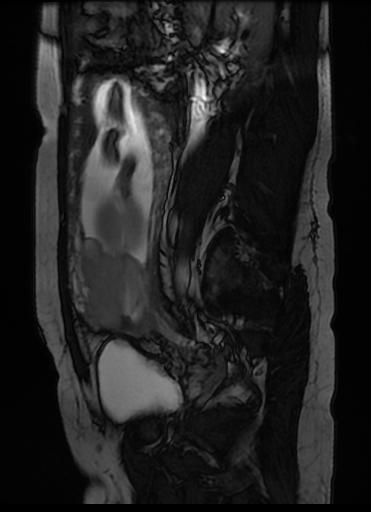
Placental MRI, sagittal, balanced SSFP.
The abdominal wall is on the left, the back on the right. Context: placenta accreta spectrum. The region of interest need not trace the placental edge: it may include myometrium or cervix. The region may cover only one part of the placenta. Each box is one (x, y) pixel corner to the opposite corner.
From top to bottom the placental region of interest covers roughly 20% of the picture. It takes up about 3% of the picture's area.
Position of the placental region of interest: box (72, 239) to (157, 338).